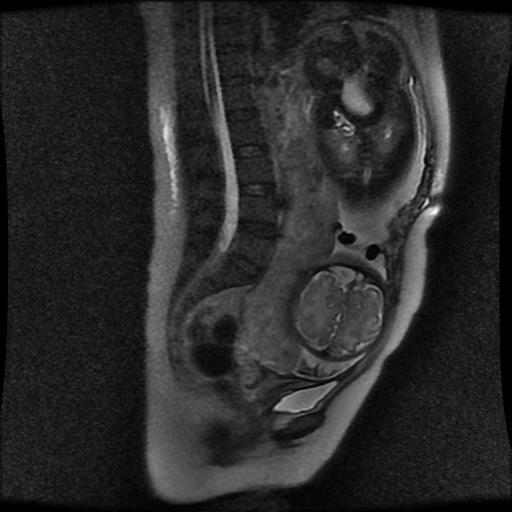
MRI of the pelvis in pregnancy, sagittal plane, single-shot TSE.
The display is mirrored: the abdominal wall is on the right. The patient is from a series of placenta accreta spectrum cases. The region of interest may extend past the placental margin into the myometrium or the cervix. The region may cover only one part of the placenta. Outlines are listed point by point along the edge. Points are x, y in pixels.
Position of the region of interest for placenta accreta: outline 289,99 285,120 266,123 279,155 285,213 276,248 244,305 233,337 237,380 246,400 252,402 291,389 299,380 293,371 298,348 283,322 283,300 297,267 330,246 337,213 334,197 309,153 299,110.
- The region takes up about 5% of the picture's area.